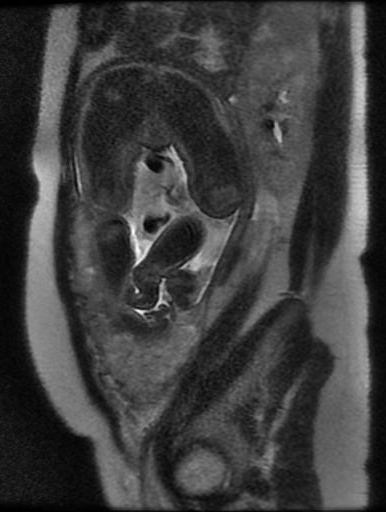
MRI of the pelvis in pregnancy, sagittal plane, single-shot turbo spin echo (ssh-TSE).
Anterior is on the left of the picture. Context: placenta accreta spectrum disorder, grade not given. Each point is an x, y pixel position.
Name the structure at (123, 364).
Placenta.
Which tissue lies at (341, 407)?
Subcutaneous fat.
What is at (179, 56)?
Maternal bowel.
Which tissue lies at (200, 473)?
Femoral head.